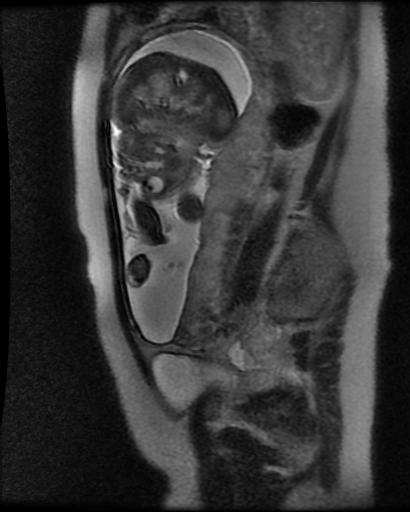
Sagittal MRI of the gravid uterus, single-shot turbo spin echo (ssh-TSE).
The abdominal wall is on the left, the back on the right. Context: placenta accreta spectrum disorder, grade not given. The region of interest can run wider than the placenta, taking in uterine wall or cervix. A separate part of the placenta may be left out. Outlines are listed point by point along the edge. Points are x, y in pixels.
Position of the placental region of interest: outline (261, 85) (267, 163) (237, 251) (229, 326) (201, 349) (183, 345) (173, 340) (203, 235) (214, 160) (235, 138).
- From top to bottom the region covers roughly 50% of the picture.
- At its thickest the region measures about 20% of its long extent.